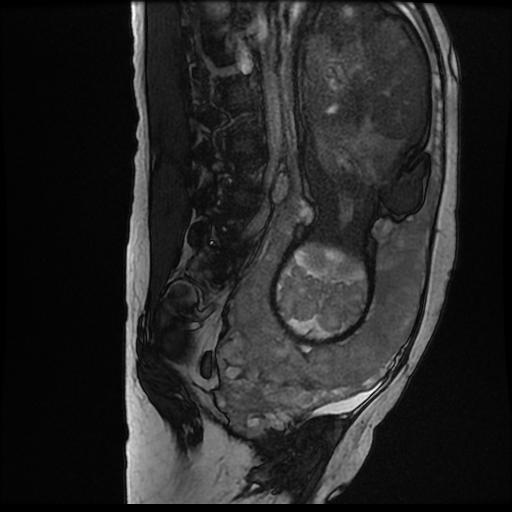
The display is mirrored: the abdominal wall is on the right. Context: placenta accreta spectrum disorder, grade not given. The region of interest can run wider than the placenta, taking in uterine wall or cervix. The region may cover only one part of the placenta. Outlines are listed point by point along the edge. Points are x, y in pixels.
Sagittal MRI of the gravid uterus, BTFE (balanced gradient echo).
The placental region of interest spans about 55% of the picture's height. It takes up about 9% of the picture's area.
{"placental region of interest": "outline 437,164 422,210 404,223 384,219 372,229 378,240 378,287 369,319 353,340 314,352 291,345 269,311 269,283 291,223 292,201 287,191 255,260 229,301 228,332 219,361 222,375 212,393 232,423 260,436 325,404 367,391 387,369 414,323 420,300 437,203"}